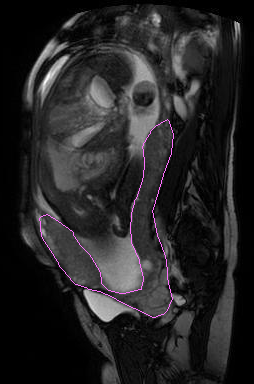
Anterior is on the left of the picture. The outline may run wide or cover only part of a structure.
MRI of the pelvis in pregnancy, sagittal plane, balanced steady-state free precession, with an outline drawn in.
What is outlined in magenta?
The placenta accreta region of interest. It spans about 50% of the picture's height. It fills about 7% of the picture.